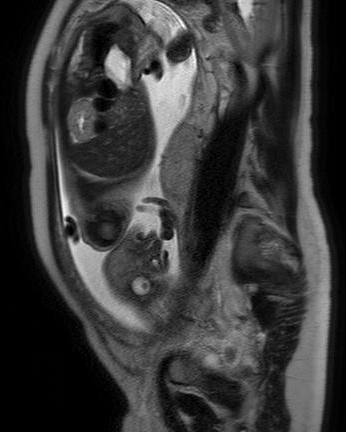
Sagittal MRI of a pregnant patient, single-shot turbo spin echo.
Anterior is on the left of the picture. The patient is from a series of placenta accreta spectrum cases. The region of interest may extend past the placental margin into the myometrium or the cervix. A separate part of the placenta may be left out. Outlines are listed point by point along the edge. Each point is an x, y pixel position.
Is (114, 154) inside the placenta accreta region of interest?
No.
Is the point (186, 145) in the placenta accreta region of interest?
Yes, it is inside.
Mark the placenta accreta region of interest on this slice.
Placenta accreta region of interest: outline (209, 105) (214, 105) (211, 125) (184, 212) (163, 188) (163, 154) (177, 125).